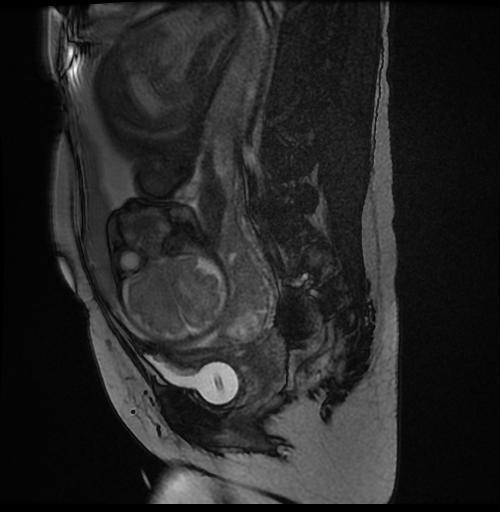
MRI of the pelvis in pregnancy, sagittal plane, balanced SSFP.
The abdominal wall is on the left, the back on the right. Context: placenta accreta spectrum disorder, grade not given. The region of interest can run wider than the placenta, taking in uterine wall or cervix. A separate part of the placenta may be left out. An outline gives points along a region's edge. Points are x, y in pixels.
Measurements: The placental region of interest fills about 6% of the picture.
Position of the placental region of interest: outline (257, 7) (264, 36) (264, 71) (245, 132) (242, 175) (245, 210) (279, 289) (273, 325) (286, 341) (286, 378) (279, 388) (255, 387) (217, 345) (236, 285) (202, 194) (207, 113) (243, 37) (244, 16).